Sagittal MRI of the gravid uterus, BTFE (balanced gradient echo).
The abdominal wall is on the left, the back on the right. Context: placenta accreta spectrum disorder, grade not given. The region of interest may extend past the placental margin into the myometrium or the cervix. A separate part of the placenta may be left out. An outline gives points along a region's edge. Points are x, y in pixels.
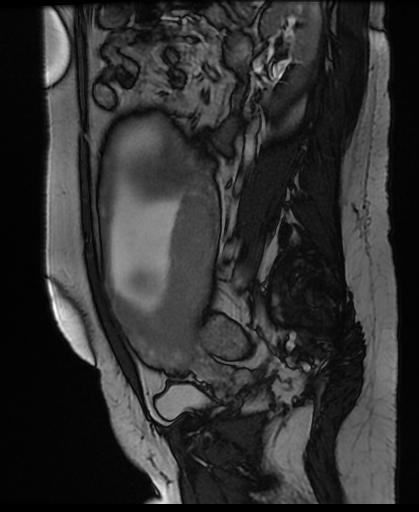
{"placental region of interest": "outline 214,192 219,198 220,232 199,349 182,373 163,371 145,364 132,347 114,316 108,291 123,298 142,317 157,315 169,287 171,244 182,199"}
From top to bottom the region covers roughly 35% of the picture. It is at most about 30% as thick as it is long.